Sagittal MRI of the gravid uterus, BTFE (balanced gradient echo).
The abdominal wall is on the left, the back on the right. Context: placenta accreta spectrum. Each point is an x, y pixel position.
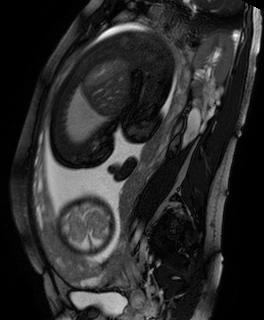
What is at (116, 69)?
Fetal trunk.
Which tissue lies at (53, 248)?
Placenta.
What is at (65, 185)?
Amniotic fluid.
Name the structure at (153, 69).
Fetal limb.
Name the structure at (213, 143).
Paraspinal muscle.